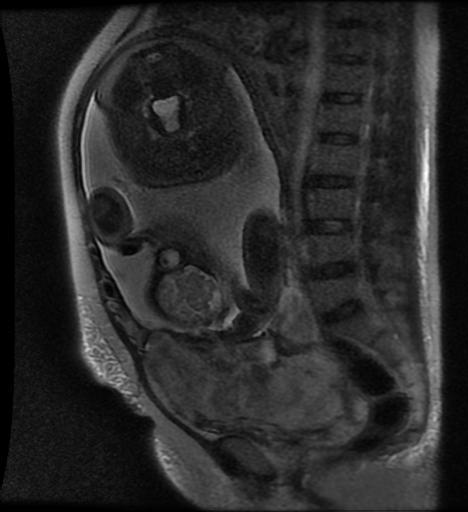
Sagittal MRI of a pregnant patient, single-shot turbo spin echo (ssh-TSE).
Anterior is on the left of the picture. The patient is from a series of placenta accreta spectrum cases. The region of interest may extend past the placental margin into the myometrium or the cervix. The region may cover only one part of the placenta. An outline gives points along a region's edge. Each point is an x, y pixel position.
Placental region of interest: outline 293,262 317,328 367,416 345,439 292,445 209,430 180,414 149,374 144,350 153,332 216,345 255,339 273,323.
The region spans about 35% of the picture's height. It is at most about 50% as thick as it is long.